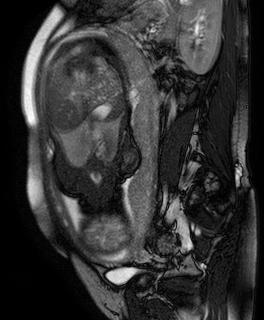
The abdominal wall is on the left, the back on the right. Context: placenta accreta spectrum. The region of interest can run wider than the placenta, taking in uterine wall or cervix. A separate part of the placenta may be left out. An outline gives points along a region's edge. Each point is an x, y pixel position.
Sagittal MRI of the gravid uterus, balanced steady-state free precession.
Placental region of interest: outline 114,26 125,30 149,58 158,101 157,188 153,212 144,240 143,254 130,261 124,261 124,258 136,232 136,219 129,190 142,163 132,122 138,87 130,80 126,64 108,34.
- The region is at most about 10% as thick as it is long.
- From top to bottom the region covers roughly 75% of the picture.